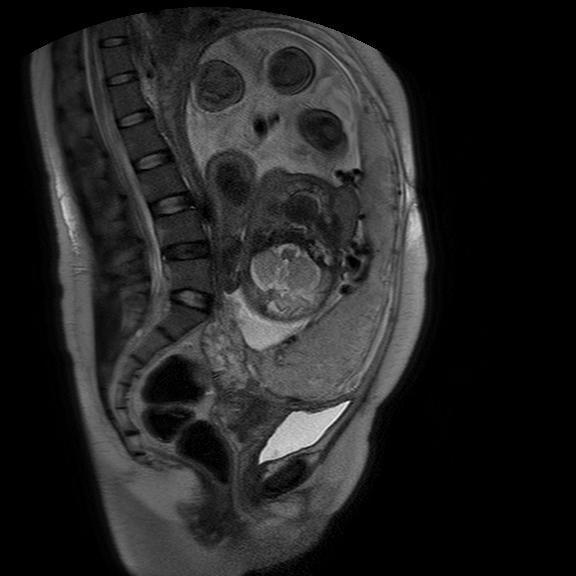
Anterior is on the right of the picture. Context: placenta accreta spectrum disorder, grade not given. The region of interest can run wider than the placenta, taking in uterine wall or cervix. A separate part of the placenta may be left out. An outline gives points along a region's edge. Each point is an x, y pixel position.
MRI of the pelvis in pregnancy, sagittal plane, single-shot turbo spin echo.
Position of the placenta accreta region of interest: outline 379,104 362,104 369,175 361,205 372,257 355,291 301,334 265,350 251,350 230,322 202,331 220,385 240,390 213,411 223,433 243,449 290,407 335,402 359,385 381,342 391,311 403,177.
- The region fills about 7% of the picture.